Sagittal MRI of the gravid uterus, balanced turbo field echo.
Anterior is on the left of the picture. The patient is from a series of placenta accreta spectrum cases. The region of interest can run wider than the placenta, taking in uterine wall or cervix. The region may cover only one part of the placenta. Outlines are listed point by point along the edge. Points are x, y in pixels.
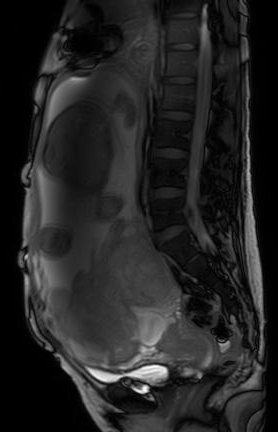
Placenta accreta region of interest: outline 136,216 180,292 180,323 212,340 205,368 157,359 128,371 91,367 60,349 40,323 34,295 60,287 71,291 78,272 92,267 115,223.
The region fills about 13% of the picture.